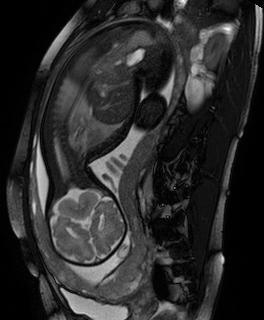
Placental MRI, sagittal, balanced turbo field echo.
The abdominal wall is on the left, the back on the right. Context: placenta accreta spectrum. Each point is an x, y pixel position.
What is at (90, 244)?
Fetal brain.
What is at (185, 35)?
Maternal bowel.
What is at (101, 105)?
Fetal trunk.
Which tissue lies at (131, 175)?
Placenta.
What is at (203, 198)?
Paraspinal muscle.